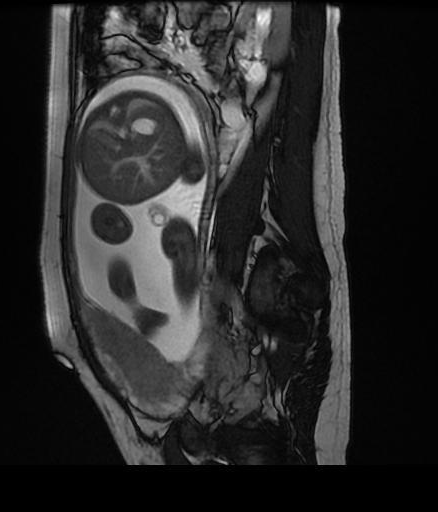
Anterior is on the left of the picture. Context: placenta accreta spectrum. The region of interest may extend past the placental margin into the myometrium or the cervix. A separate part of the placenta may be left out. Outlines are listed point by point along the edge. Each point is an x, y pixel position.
MRI of the pelvis in pregnancy, sagittal plane, balanced steady-state free precession.
The placental region of interest takes up about 4% of the picture's area.
Placental region of interest: outline 206,253 213,281 213,340 205,368 180,410 166,422 157,422 139,413 101,368 86,335 76,293 122,322 168,363 181,362 195,351 203,334 201,295.